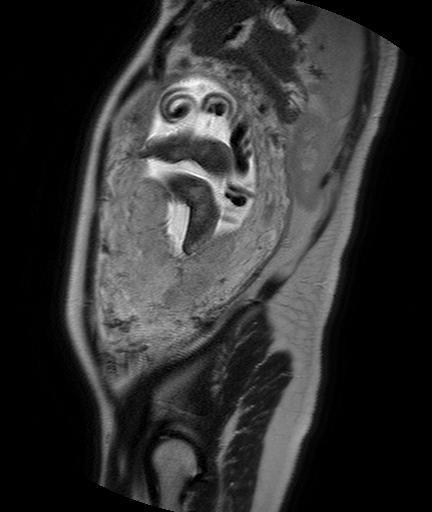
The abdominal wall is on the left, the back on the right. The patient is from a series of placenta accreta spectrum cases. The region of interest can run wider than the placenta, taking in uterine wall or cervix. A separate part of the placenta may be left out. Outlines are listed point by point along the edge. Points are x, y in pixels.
Sagittal MRI of the gravid uterus, single-shot TSE.
The region of interest for placenta accreta fills about 7% of the picture. From top to bottom the region covers roughly 40% of the picture.
Region of interest for placenta accreta: outline 126,153 132,173 157,187 174,258 187,260 236,234 208,314 185,345 167,356 129,359 109,350 95,306 102,205.